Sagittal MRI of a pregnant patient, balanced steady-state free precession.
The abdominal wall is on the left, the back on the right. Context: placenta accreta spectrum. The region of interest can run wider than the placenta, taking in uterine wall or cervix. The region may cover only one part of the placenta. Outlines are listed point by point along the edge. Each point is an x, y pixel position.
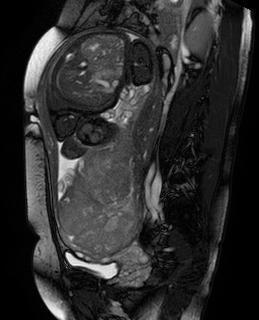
- From top to bottom the placenta accreta region of interest covers roughly 45% of the picture.
Position of the placenta accreta region of interest: outline 149,114 159,117 159,121 145,171 137,234 108,259 82,260 59,236 55,206 77,180 78,165 91,150 117,140 130,123.